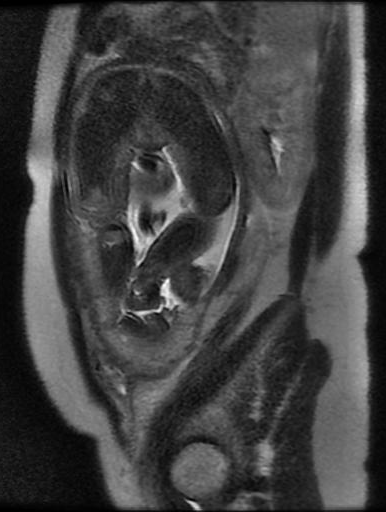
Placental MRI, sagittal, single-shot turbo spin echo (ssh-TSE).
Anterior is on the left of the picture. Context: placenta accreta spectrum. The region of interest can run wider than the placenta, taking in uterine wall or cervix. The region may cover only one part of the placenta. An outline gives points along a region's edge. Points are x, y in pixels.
Placenta accreta region of interest: outline (65, 219) (74, 219) (95, 234) (103, 285) (123, 328) (146, 336) (161, 334) (190, 310) (208, 303) (180, 362) (163, 377) (130, 374) (107, 360) (75, 284) (65, 249).
Measurements: At its thickest the region measures about 25% of its long extent. From top to bottom the region covers roughly 30% of the picture.